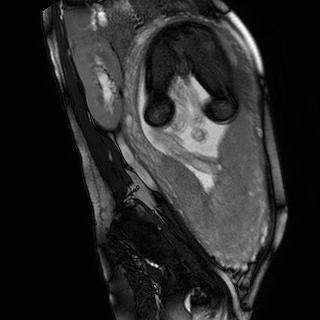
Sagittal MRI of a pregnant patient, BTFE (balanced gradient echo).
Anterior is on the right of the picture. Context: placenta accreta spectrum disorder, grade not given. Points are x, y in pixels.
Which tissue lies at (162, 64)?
Fetal limb.
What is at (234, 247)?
Placenta.
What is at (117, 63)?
Maternal kidney.
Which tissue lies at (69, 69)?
Paraspinal muscle.